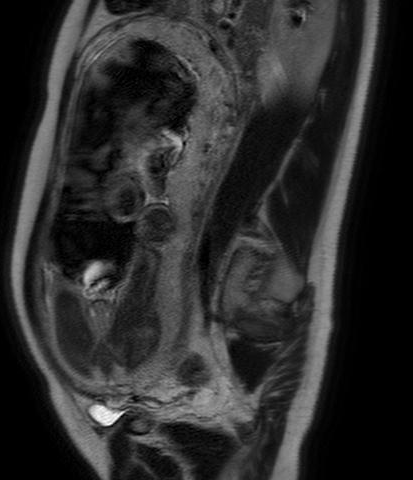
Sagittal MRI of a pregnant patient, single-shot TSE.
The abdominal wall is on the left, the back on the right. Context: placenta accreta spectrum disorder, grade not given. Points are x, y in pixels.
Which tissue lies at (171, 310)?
Placenta.
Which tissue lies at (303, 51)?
Maternal kidney.
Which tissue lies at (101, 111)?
Fetal trunk.
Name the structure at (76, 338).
Fetal limb.
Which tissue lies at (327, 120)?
Paraspinal muscle.